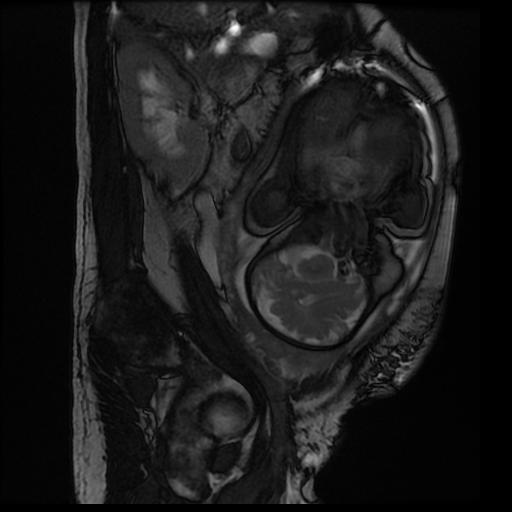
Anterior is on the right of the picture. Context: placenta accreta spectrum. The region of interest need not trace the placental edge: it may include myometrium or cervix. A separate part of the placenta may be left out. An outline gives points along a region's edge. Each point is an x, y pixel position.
Sagittal MRI of the gravid uterus, balanced turbo field echo.
Region of interest for placenta accreta: outline 229,302 234,323 248,343 282,378 323,375 348,352 306,351 281,343 260,331 245,310.
The region spans about 15% of the picture's height. At its thickest the region measures about 25% of its long extent.